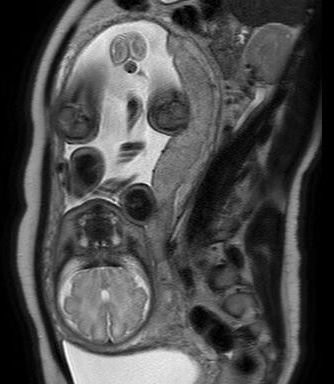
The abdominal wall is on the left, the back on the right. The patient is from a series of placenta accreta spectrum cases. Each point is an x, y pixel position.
Sagittal MRI of a pregnant patient, single-shot fast spin echo.
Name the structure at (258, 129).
Iliopsoas muscle.
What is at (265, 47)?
Maternal kidney.
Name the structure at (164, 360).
Maternal bladder.
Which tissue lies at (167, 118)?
Fetal limb.
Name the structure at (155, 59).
Amniotic fluid.